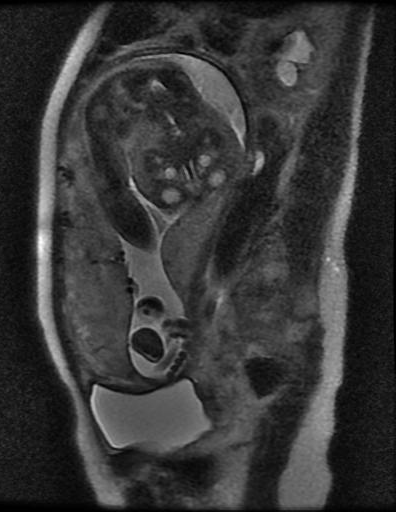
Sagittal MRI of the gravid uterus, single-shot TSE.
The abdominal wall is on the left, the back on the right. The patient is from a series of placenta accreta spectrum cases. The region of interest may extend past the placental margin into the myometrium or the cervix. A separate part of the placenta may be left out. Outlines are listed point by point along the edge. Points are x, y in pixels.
The placental region of interest spans about 55% of the picture's height.
Placental region of interest: outline (80, 105) (91, 181) (118, 235) (131, 289) (129, 358) (137, 371) (164, 381) (160, 387) (116, 389) (94, 378) (71, 344) (55, 196) (68, 124).